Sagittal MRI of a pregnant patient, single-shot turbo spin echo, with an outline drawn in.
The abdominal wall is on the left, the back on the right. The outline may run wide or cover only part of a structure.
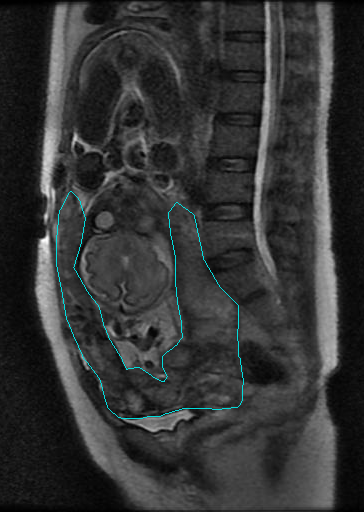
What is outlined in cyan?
The region of interest for placenta accreta. From top to bottom the region covers roughly 45% of the picture.